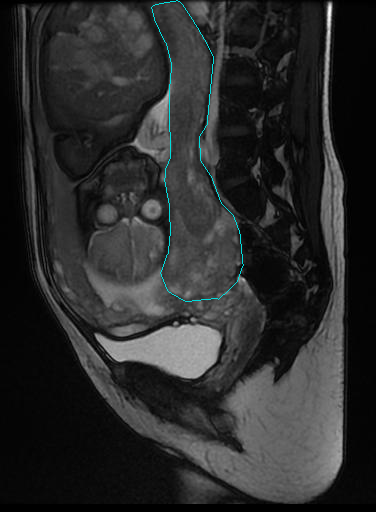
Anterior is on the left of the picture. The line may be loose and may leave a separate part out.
MRI of the pelvis in pregnancy, sagittal plane, balanced steady-state free precession, with an outline drawn in.
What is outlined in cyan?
The placental region of interest. It spans about 60% of the picture's height. It fills about 7% of the picture.